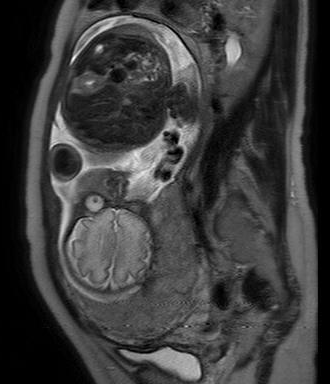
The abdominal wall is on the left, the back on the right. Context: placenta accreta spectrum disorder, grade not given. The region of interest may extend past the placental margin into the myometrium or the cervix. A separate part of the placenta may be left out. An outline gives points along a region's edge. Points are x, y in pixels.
Sagittal MRI of the gravid uterus, single-shot fast spin echo.
Placenta accreta region of interest: outline 174,184 184,185 205,257 205,310 193,325 170,340 153,345 114,342 91,329 70,294 68,281 78,295 104,304 121,303 138,293 159,262 159,241 150,205 167,186.
- The region spans about 40% of the picture's height.
- At its thickest the region measures about 35% of its long extent.